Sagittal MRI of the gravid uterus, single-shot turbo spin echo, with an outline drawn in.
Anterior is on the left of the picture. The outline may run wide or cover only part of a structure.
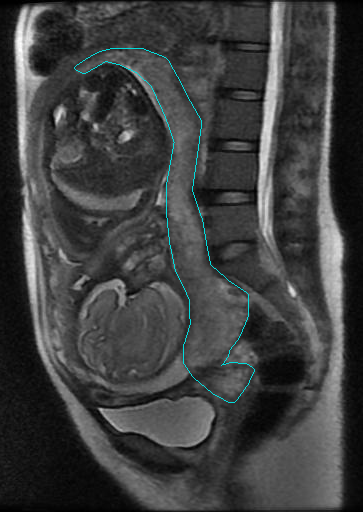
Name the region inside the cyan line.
The placenta accreta region of interest. It spans about 70% of the picture's height.